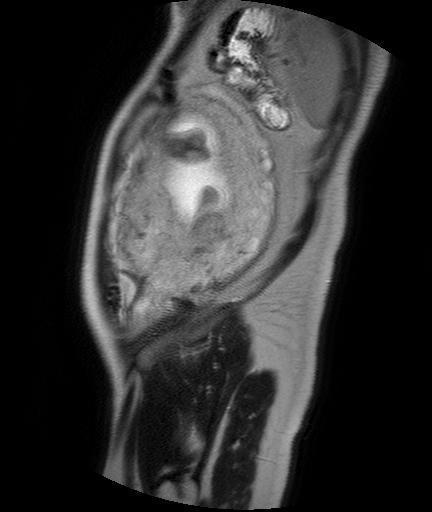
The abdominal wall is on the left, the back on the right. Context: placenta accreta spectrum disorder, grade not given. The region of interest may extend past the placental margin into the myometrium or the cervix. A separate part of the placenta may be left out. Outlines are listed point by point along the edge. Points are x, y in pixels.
MRI of the pelvis in pregnancy, sagittal plane, single-shot TSE, slices from one side toward the other.
Image 1: placental region of interest, outline (131, 182) (155, 188) (189, 229) (211, 216) (219, 221) (227, 256) (221, 282) (177, 291) (128, 284) (105, 234).
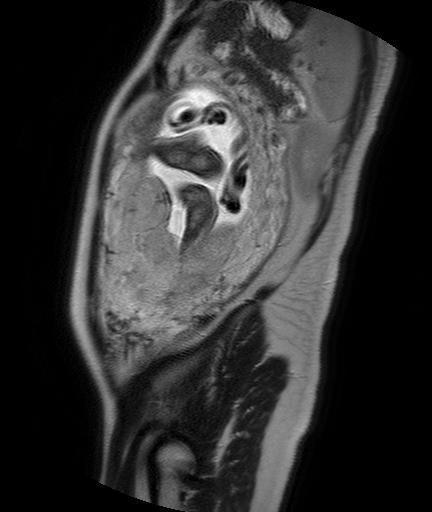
Image 2: region of interest, outline (126, 148) (139, 175) (153, 178) (167, 194) (177, 255) (236, 225) (213, 317) (183, 337) (144, 343) (117, 331) (102, 304) (102, 227).
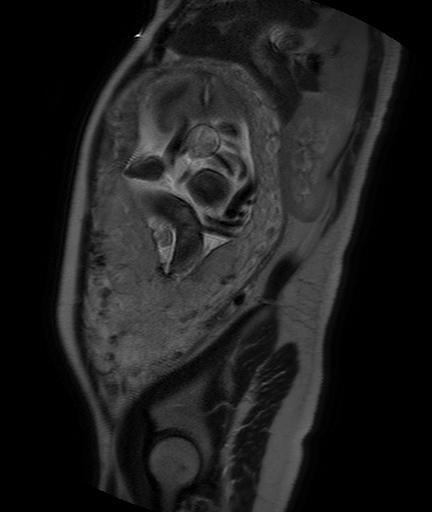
Image 3: region of interest, outline (115, 172) (171, 282) (185, 281) (234, 242) (228, 304) (187, 356) (131, 387) (107, 381) (92, 360) (86, 325) (90, 234).
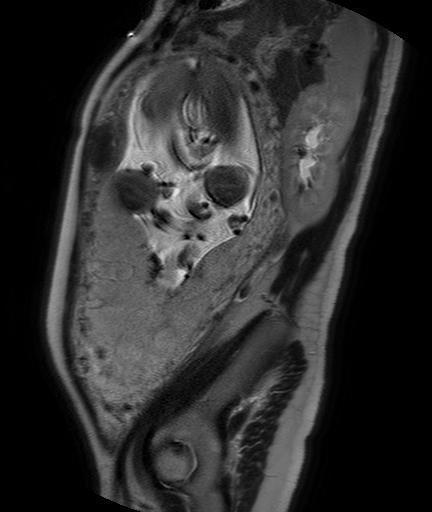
Image 4: region of interest, outline (98, 173) (105, 173) (138, 226) (154, 279) (168, 294) (212, 249) (242, 231) (216, 318) (187, 362) (127, 410) (107, 406) (90, 388) (72, 336) (83, 224).
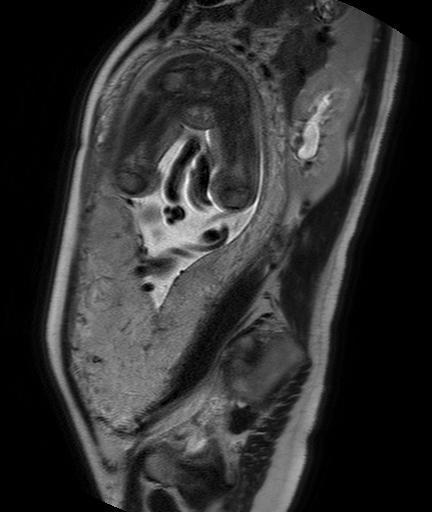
Image 5: region of interest, outline (104, 193) (121, 193) (130, 211) (153, 311) (164, 309) (180, 272) (243, 234) (163, 392) (126, 431) (108, 428) (89, 411) (69, 360) (84, 232) (91, 206).
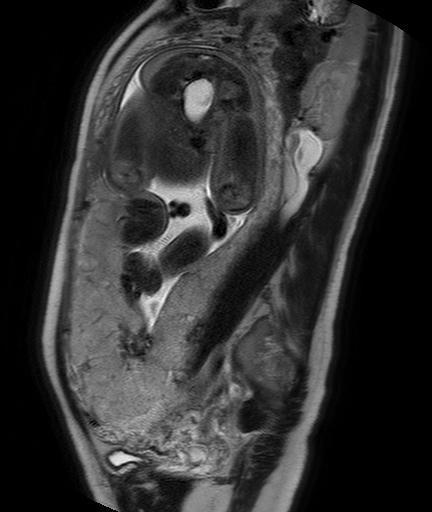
Image 6: region of interest, outline (101, 177) (122, 199) (125, 235) (117, 281) (146, 337) (184, 274) (238, 227) (233, 259) (183, 359) (187, 385) (218, 438) (219, 454) (197, 469) (163, 464) (106, 438) (91, 427) (72, 386) (75, 258) (84, 209).
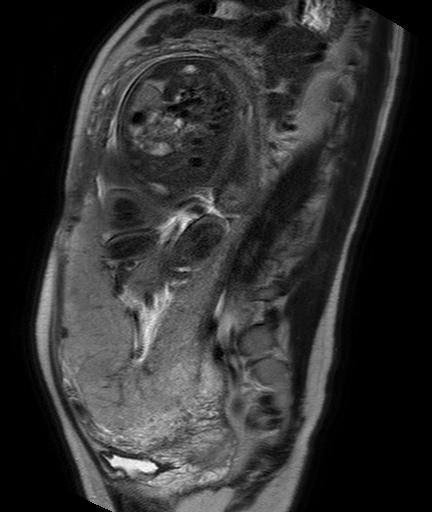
Image 7: region of interest, outline (94, 181) (96, 240) (112, 301) (123, 312) (127, 348) (142, 366) (150, 362) (183, 287) (233, 232) (205, 319) (220, 421) (229, 436) (215, 461) (177, 464) (114, 452) (93, 441) (76, 417) (61, 381) (59, 291).
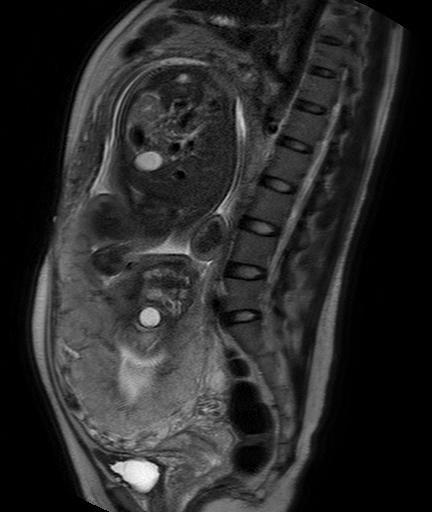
Image 8: region of interest, outline (82, 226) (106, 295) (113, 361) (126, 396) (138, 394) (163, 368) (180, 328) (206, 298) (204, 315) (224, 365) (215, 422) (228, 434) (213, 464) (196, 465) (177, 454) (110, 451) (67, 405) (56, 374) (57, 292) (60, 267).
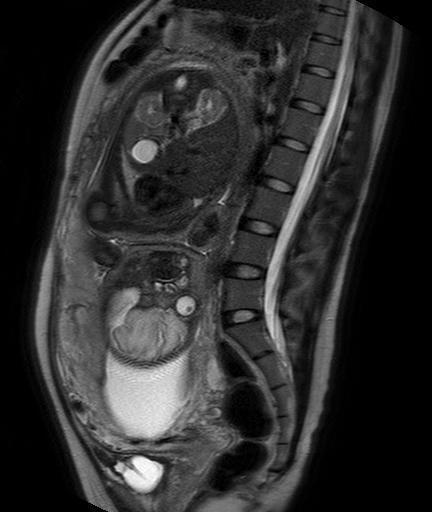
Image 9: region of interest, outline (79, 214) (101, 315) (102, 401) (114, 427) (69, 400) (57, 369) (62, 250).